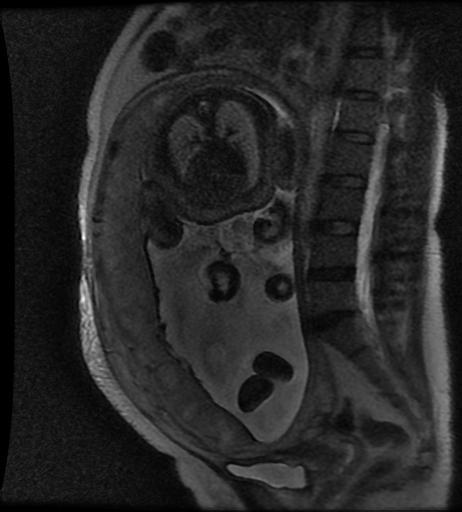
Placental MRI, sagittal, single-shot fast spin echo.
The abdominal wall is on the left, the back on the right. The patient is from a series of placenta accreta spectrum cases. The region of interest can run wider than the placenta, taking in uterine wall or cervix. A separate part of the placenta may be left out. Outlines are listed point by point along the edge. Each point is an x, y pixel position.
Placental region of interest: outline 129,150 136,165 151,287 169,349 211,402 227,411 259,443 292,444 303,436 322,433 351,436 359,448 349,469 326,469 279,452 243,458 201,446 189,440 147,392 110,338 93,291 96,223 109,166.
From top to bottom the region covers roughly 60% of the picture. It is at most about 15% as thick as it is long.